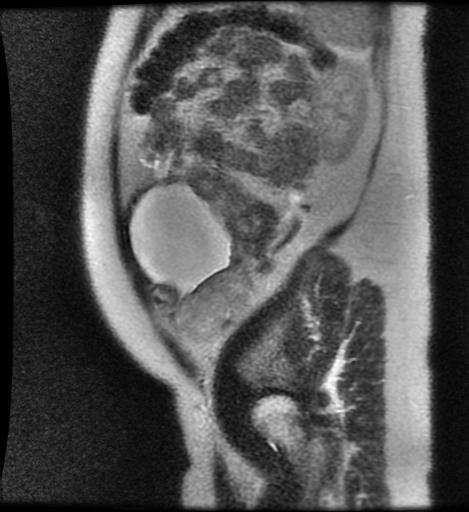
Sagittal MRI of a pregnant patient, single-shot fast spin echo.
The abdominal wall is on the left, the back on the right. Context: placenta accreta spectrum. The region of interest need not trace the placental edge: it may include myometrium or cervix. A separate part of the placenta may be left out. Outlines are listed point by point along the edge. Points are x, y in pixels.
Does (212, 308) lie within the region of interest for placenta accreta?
Yes.
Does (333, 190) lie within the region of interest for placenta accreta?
No, it lies outside the region.
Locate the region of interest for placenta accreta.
Region of interest for placenta accreta: outline 235,265 244,279 242,309 215,338 192,334 153,289 160,285 175,296 179,305 216,275.